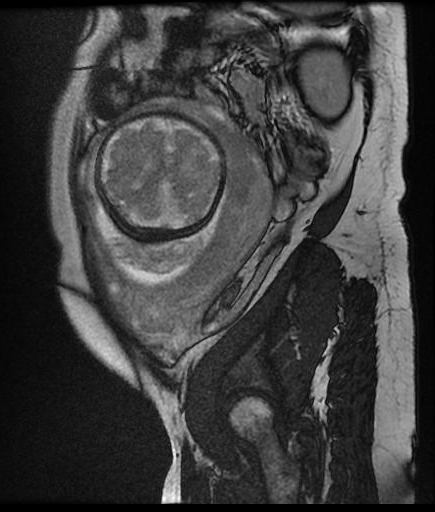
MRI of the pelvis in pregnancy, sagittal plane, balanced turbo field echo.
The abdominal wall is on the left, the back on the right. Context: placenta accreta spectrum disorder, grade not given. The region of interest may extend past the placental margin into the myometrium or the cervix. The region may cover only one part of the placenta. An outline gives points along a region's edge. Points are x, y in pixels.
The placental region of interest spans about 50% of the picture's height. It fills about 7% of the picture.
{"placental region of interest": "outline 161,98 195,100 224,110 247,129 272,181 271,216 264,230 202,316 187,347 163,365 142,351 114,317 91,251 94,229 123,281 141,290 162,287 195,266 220,226 229,171 222,138 208,119 164,107 139,110 117,121 137,105"}